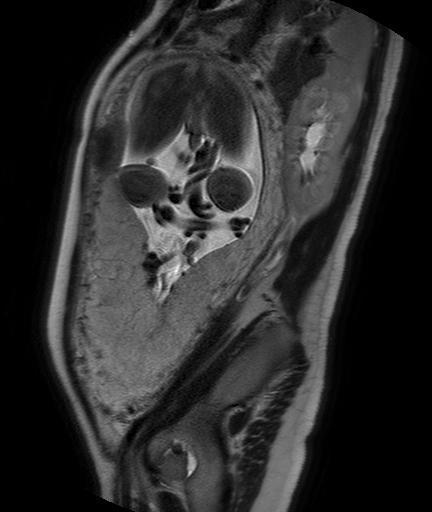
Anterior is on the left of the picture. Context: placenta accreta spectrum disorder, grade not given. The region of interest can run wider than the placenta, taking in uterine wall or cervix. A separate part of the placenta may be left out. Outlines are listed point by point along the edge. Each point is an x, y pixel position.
Sagittal MRI of a pregnant patient, single-shot turbo spin echo (ssh-TSE).
From top to bottom the placental region of interest covers roughly 50% of the picture. It fills about 9% of the picture.
Placental region of interest: outline (111, 171) (141, 229) (144, 283) (159, 310) (204, 259) (243, 238) (238, 266) (194, 345) (150, 406) (127, 420) (100, 412) (75, 375) (84, 214) (95, 182).